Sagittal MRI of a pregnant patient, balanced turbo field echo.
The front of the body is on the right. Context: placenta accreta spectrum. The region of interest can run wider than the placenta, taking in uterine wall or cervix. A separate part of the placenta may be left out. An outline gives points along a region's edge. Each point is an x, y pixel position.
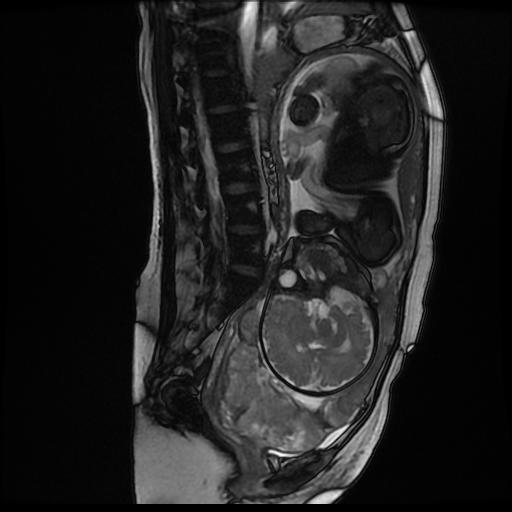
{"placental region of interest": "outline (395, 274) (379, 302) (382, 339) (374, 362) (364, 376) (315, 410) (273, 387) (256, 351) (254, 309) (237, 310) (225, 326) (202, 397) (220, 433) (251, 452) (272, 448) (297, 453) (313, 449) (357, 416) (392, 337) (397, 314)"}
From top to bottom the region covers roughly 35% of the picture. It takes up about 5% of the picture's area.